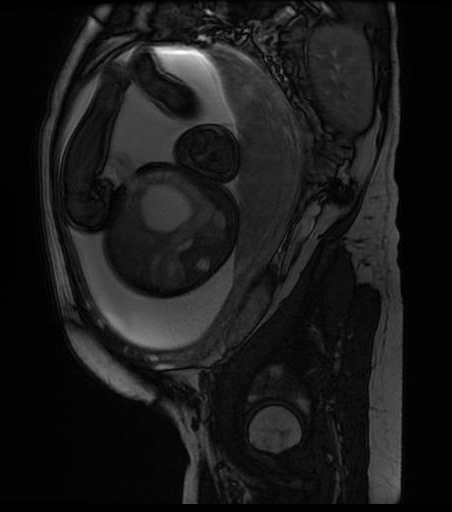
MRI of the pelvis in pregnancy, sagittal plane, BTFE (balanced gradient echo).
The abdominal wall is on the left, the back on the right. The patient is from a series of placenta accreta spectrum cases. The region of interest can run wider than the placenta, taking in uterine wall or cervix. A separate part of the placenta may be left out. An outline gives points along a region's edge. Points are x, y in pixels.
Placental region of interest: outline 217,42 251,47 301,121 296,212 223,337 198,365 158,368 147,360 148,354 174,353 197,342 214,323 234,283 243,157 238,124 210,55.
- The region is at most about 20% as thick as it is long.
- It takes up about 6% of the picture's area.